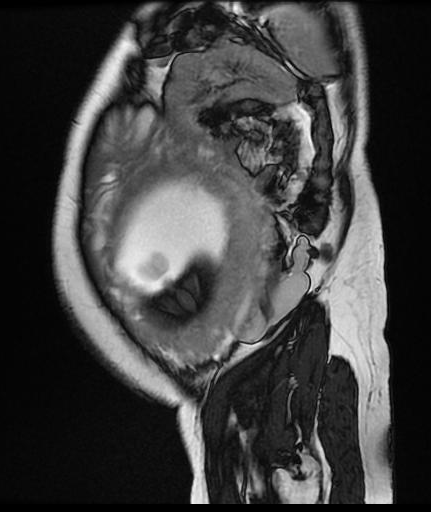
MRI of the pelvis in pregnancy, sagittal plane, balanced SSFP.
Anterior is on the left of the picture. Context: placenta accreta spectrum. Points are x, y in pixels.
Amniotic fluid: (166, 234).
Placenta: (242, 310).
Subcutaneous fat: (348, 313) and (105, 332).
Gluteal muscle: (336, 428).